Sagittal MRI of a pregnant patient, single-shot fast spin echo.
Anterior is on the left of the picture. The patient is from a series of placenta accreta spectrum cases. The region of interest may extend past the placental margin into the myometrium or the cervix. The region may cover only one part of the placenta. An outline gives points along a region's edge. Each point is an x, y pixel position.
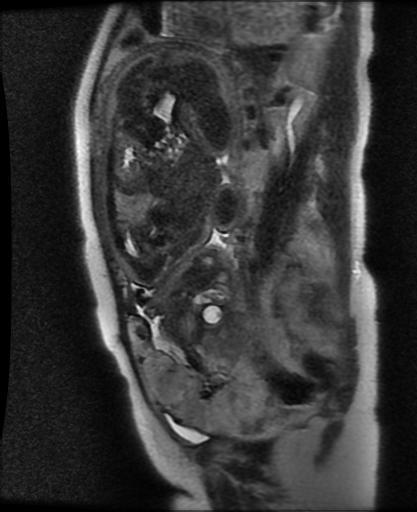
Position of the placental region of interest: outline 125,284 135,310 149,325 153,348 168,353 176,364 200,378 223,380 238,368 241,358 247,357 271,400 288,412 280,433 272,439 248,442 213,437 173,423 146,382 130,343.
The region spans about 30% of the picture's height.